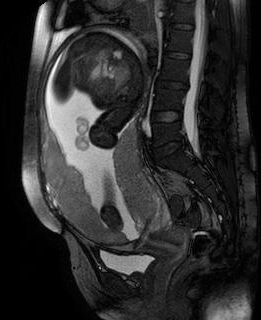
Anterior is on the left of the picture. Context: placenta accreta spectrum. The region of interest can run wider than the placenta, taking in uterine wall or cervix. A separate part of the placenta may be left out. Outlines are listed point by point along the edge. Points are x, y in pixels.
Placental MRI, sagittal, balanced SSFP.
The region of interest for placenta accreta spans about 45% of the picture's height.
Region of interest for placenta accreta: outline 137,119 142,154 161,189 168,212 176,226 187,229 186,250 178,259 170,260 160,252 153,251 119,252 97,244 77,232 60,215 45,190 43,149 50,131 67,165 81,178 102,227 113,233 122,233 128,242 137,240 140,234 120,188 115,170 114,149 122,134.